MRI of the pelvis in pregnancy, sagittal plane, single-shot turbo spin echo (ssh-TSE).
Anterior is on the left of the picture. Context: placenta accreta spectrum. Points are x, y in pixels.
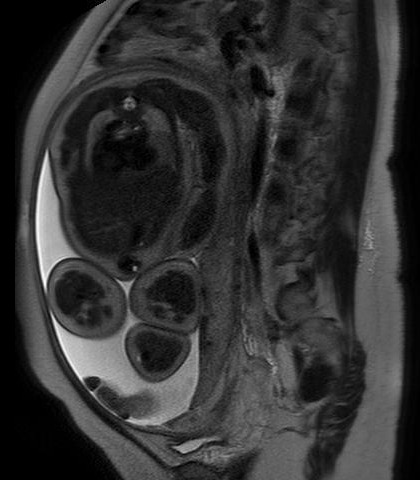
Position of the paraspinal muscle: (355, 143) and (336, 252).
Position of the maternal vertebral body: (290, 174).
Position of the amniotic fluid: (47, 206).
Position of the fetal trunk: (121, 241).
Position of the placenta: (212, 256).
Position of the subcutaneous fat: (372, 319) and (364, 444).
Position of the myometrium: (201, 411).